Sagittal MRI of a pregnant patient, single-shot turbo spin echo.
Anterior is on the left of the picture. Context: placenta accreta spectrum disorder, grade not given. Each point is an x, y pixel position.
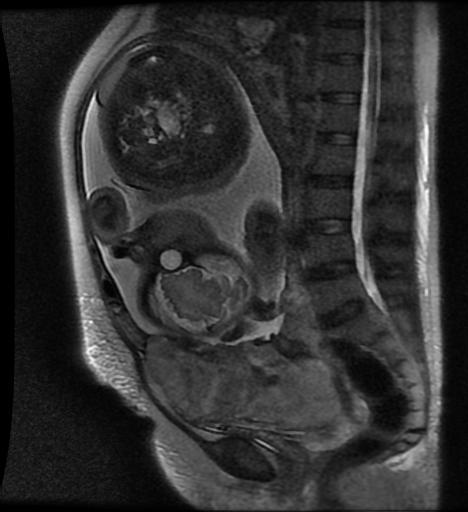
Maternal bowel: (248, 60).
Maternal vertebral body: (324, 137).
Placenta: (217, 356).
Rectum or sigmoid colon: (389, 406).
Subcutaneous fat: (415, 481).